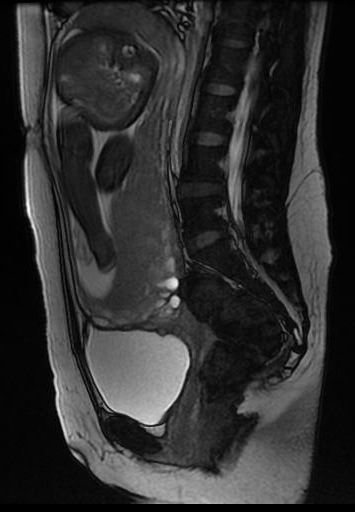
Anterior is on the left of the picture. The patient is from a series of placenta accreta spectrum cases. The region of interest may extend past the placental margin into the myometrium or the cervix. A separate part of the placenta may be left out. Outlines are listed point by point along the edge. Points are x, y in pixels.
MRI of the pelvis in pregnancy, sagittal plane, balanced SSFP.
At its thickest the placental region of interest measures about 25% of its long extent.
Position of the placental region of interest: outline (171, 98) (175, 104) (167, 186) (184, 257) (182, 277) (178, 289) (141, 323) (106, 329) (94, 324) (83, 307) (107, 297) (119, 275) (111, 200) (137, 159) (134, 141) (138, 129) (149, 112).